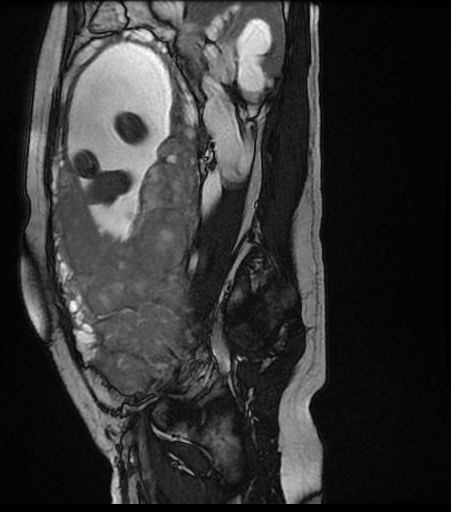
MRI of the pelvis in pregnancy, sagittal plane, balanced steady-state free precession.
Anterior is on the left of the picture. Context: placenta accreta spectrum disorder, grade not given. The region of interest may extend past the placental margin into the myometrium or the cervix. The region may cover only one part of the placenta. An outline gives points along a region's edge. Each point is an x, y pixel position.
Position of the placental region of interest: outline 188,94 197,111 199,201 186,333 173,368 155,386 115,388 86,369 66,325 53,259 54,144 74,169 103,233 122,244 137,220 141,187.
Measurements: From top to bottom the region covers roughly 60% of the picture. It fills about 11% of the picture.